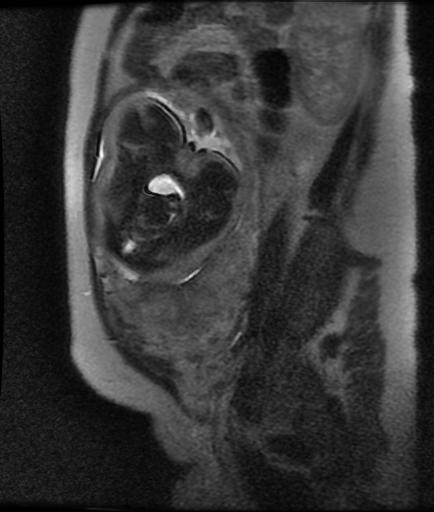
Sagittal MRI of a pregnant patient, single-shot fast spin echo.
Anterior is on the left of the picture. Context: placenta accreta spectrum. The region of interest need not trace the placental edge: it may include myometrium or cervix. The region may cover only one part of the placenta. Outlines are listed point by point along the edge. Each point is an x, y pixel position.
The placental region of interest takes up about 6% of the picture's area.
{"placental region of interest": "outline 249,200 256,212 254,260 233,329 232,363 222,380 198,387 134,351 105,292 99,260 106,257 120,279 143,285 192,280 238,229"}